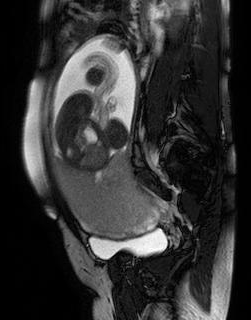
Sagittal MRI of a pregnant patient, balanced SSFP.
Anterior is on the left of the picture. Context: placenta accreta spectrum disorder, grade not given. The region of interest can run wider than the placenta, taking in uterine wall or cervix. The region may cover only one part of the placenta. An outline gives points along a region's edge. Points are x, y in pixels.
Region of interest for placenta accreta: outline (129, 148) (135, 178) (143, 189) (166, 203) (166, 213) (150, 231) (136, 237) (97, 237) (81, 227) (58, 190) (52, 157) (66, 168) (93, 173) (98, 183) (111, 159).
Measurements: The region is at most about 50% as thick as it is long.